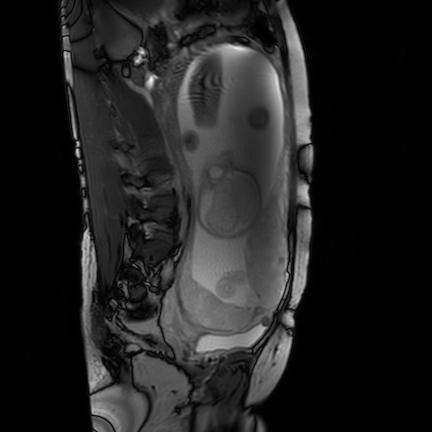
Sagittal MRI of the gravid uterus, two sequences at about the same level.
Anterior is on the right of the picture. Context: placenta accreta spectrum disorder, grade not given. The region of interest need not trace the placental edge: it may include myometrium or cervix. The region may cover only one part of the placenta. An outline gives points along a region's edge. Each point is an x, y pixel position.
Image 1, BTFE (balanced gradient echo): placenta accreta region of interest, outline 278,194 274,194 257,218 247,246 247,269 261,302 249,307 216,299 192,280 185,251 159,318 168,342 180,344 193,341 205,331 243,328 274,306 288,280 289,259 289,208.
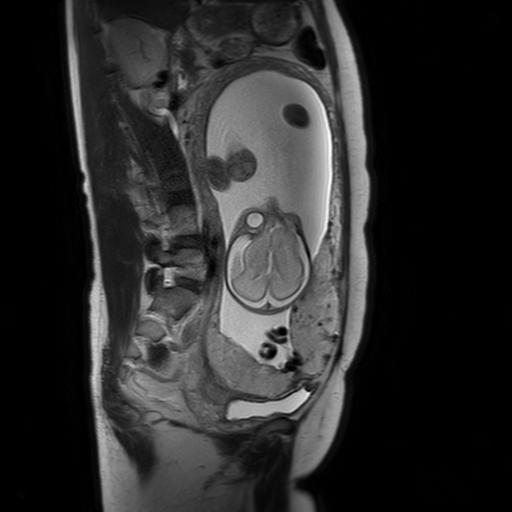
Image 2, single-shot turbo spin echo (ssh-TSE): region of interest, outline 330,224 317,252 312,282 296,301 290,323 296,368 285,371 264,366 218,331 220,277 182,382 195,412 208,427 222,414 229,398 275,397 325,367 341,318.